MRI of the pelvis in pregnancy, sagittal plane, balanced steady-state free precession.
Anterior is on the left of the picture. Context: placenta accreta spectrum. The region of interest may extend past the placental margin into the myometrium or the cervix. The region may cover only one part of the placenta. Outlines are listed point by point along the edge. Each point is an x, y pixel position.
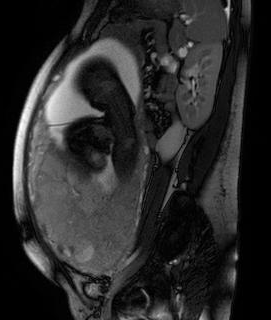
Placenta accreta region of interest: outline (142, 141) (146, 141) (149, 169) (135, 241) (113, 275) (80, 273) (63, 263) (37, 224) (30, 192) (38, 153) (51, 145) (54, 155) (81, 184) (94, 181) (107, 198) (132, 178).
- The region fills about 11% of the picture.